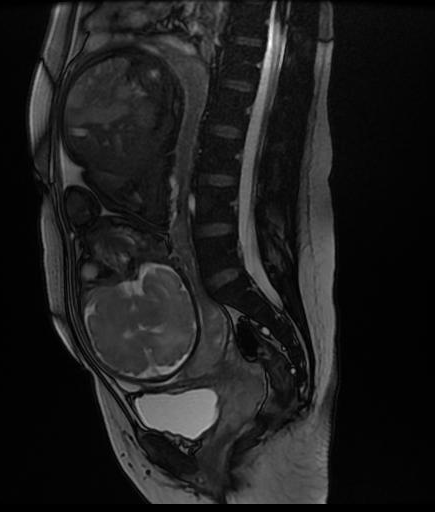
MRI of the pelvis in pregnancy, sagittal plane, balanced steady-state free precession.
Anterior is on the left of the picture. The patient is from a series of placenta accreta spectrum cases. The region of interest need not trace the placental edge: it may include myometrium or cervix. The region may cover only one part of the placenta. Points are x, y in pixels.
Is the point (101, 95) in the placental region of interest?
No.
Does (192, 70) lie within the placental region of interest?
Yes.